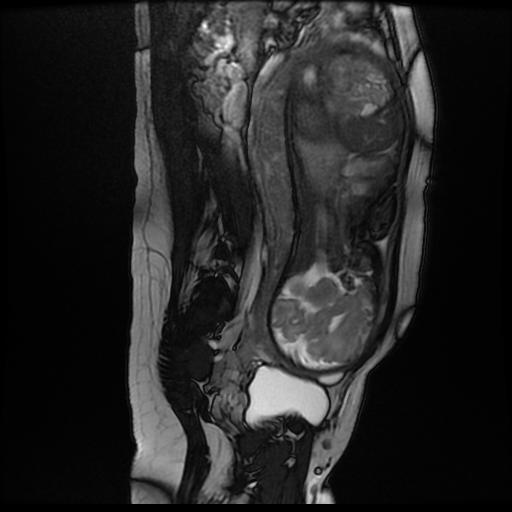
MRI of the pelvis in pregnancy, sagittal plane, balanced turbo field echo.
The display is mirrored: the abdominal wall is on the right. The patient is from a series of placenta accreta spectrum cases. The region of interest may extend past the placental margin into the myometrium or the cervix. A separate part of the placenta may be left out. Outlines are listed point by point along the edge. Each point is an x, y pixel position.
{"placental region of interest": "outline 292,52 260,101 251,139 263,230 263,272 253,315 253,334 257,353 263,359 281,363 271,348 264,322 267,299 284,263 294,224 282,119 286,81 294,58"}
From top to bottom the region covers roughly 60% of the picture. It fills about 3% of the picture.